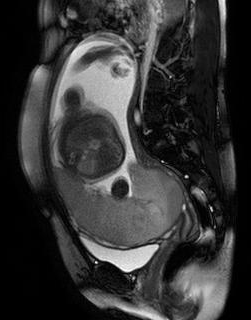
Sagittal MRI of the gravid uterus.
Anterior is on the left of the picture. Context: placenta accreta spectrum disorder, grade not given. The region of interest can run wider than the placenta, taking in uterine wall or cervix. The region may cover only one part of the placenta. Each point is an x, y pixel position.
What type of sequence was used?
Balanced turbo field echo.
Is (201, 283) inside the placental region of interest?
No, it lies outside the region.
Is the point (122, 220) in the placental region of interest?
Yes.
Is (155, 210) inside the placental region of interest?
Yes, it is inside.